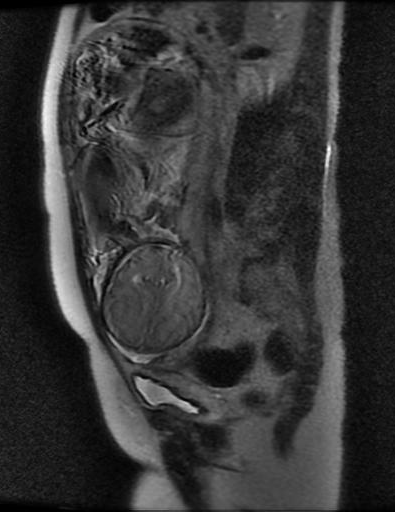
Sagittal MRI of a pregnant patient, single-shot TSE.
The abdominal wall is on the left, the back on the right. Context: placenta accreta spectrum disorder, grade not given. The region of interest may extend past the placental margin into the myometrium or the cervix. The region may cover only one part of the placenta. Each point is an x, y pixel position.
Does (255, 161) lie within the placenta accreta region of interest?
No, it lies outside the region.
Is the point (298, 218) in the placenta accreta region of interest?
No, it lies outside the region.
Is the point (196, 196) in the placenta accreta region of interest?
Yes.